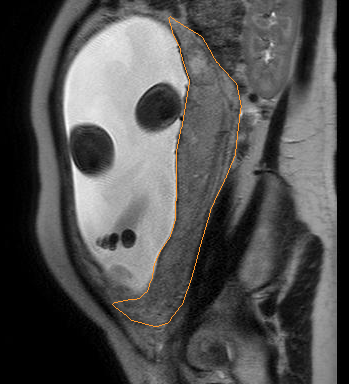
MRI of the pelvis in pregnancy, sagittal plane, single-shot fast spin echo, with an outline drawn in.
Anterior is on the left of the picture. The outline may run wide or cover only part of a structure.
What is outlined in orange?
The region of interest for placenta accreta. It is at most about 20% as thick as it is long.